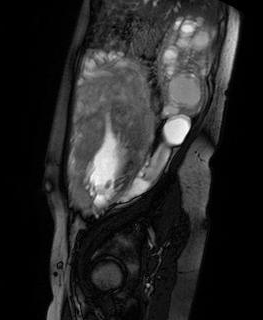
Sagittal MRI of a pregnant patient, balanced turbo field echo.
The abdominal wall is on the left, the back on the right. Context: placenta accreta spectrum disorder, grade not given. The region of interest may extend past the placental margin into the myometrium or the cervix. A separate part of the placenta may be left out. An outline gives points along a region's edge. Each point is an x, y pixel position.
- The placenta accreta region of interest fills about 5% of the picture.
Position of the placenta accreta region of interest: outline 119,101 150,107 152,116 151,142 119,196 105,208 94,213 84,214 82,209 75,204 68,170 74,119 86,109 97,110 102,116 101,139 82,173 83,183 90,192 92,204 99,208 109,202 120,190 134,167 132,157 125,143 114,131 114,105.